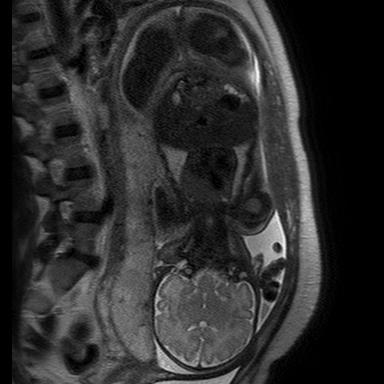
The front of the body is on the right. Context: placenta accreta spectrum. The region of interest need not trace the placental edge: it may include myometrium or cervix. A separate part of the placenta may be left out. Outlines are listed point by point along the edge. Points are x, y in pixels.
Placental MRI, sagittal, single-shot fast spin echo.
Position of the region of interest for placenta accreta: outline 112,104 118,212 115,240 97,288 108,353 86,381 138,381 158,375 149,335 151,135 137,117.
Measurements: From top to bottom the region covers roughly 70% of the picture.